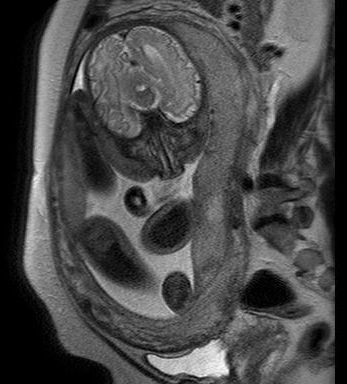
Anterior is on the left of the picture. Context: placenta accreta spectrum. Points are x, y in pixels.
Placental MRI, sagittal, single-shot turbo spin echo (ssh-TSE).
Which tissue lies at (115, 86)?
Fetal brain.
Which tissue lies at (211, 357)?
Maternal bladder.
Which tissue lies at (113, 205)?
Amniotic fluid.
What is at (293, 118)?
Iliopsoas muscle.
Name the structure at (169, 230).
Fetal limb.